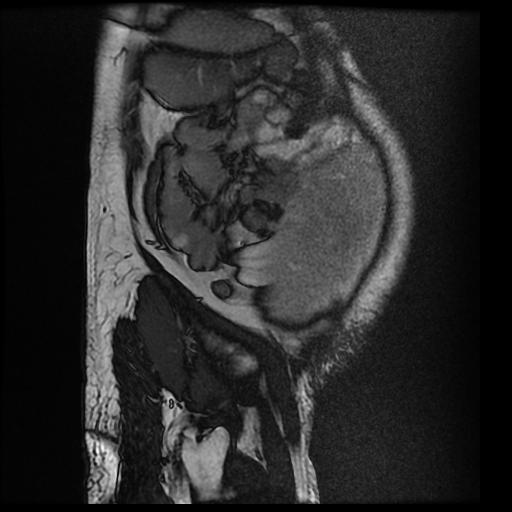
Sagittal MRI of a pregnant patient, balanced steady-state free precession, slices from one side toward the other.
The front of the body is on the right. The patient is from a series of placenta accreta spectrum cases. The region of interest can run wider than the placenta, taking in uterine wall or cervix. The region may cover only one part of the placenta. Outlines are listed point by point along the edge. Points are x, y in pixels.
Image 1: placenta accreta region of interest, outline 350,145 318,161 270,235 264,309 291,319 351,289 379,198 369,159.
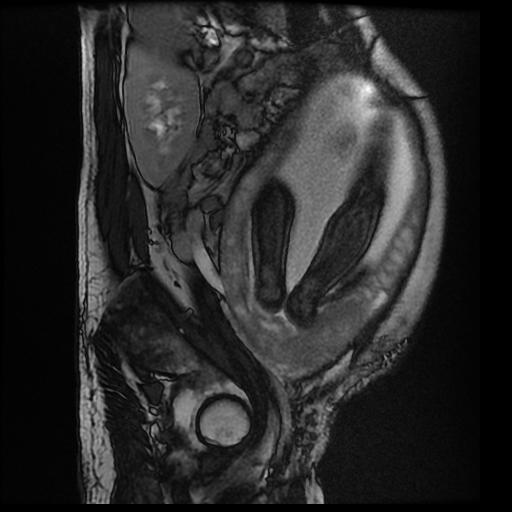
Image 2: region of interest, outline 232,203 223,222 223,283 240,327 265,360 290,376 326,361 359,332 376,309 367,300 348,300 289,336 271,334 252,315 244,224.
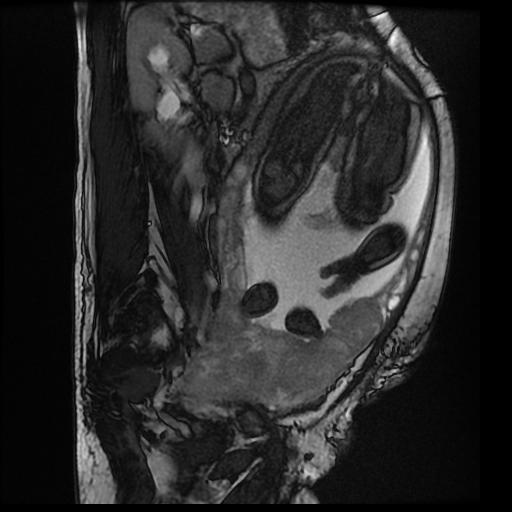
Image 3: region of interest, outline 219,276 190,362 161,395 197,414 221,415 240,397 291,414 318,408 382,323 382,306 367,294 335,312 317,338 256,327 238,312 237,294.
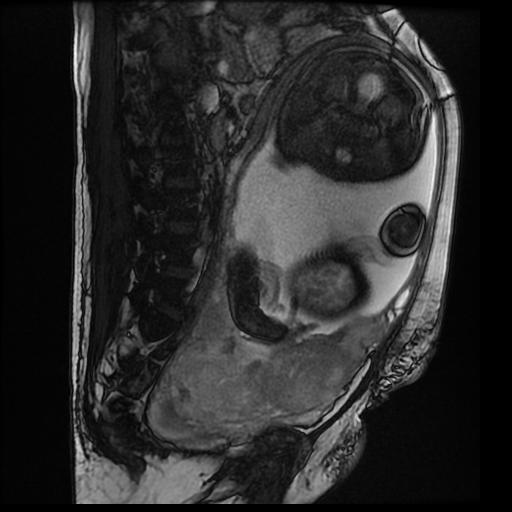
Image 4: region of interest, outline 225,229 212,291 150,400 152,428 173,443 235,442 271,421 309,424 341,395 388,322 380,314 359,318 274,352 240,342 226,305.
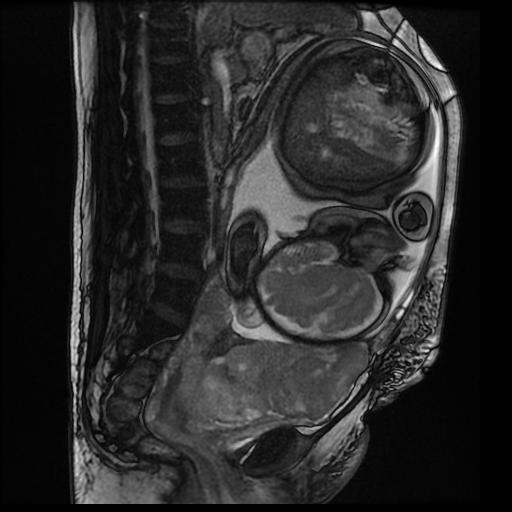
Image 5: region of interest, outline 214,263 186,336 149,395 147,427 183,451 202,454 279,427 324,421 352,391 371,352 367,342 313,346 236,334.
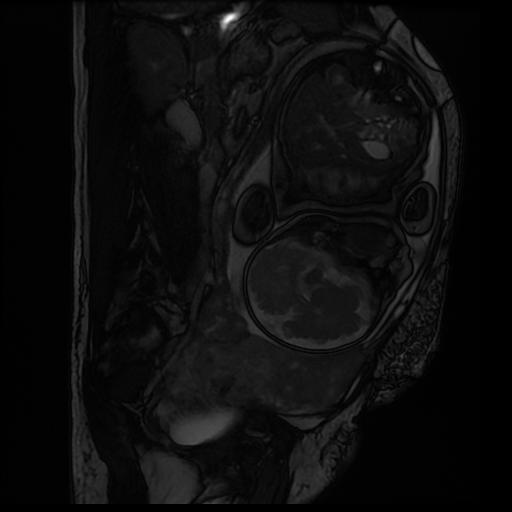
Image 6: region of interest, outline 226,285 210,289 193,307 188,337 155,386 145,424 160,427 208,410 328,417 339,409 364,349 289,354 248,332.
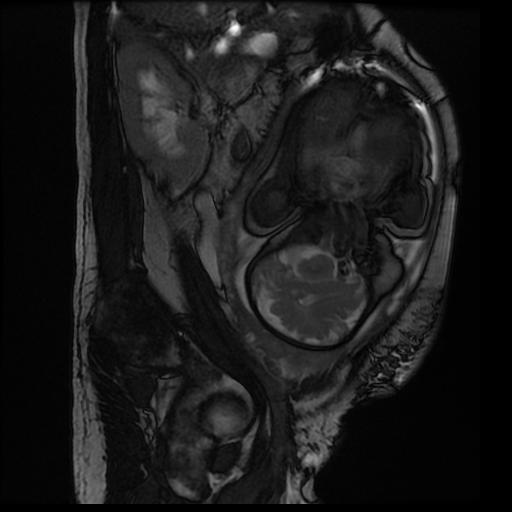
Image 7: region of interest, outline 229,302 234,323 248,343 282,378 323,375 348,352 306,351 281,343 260,331 245,310.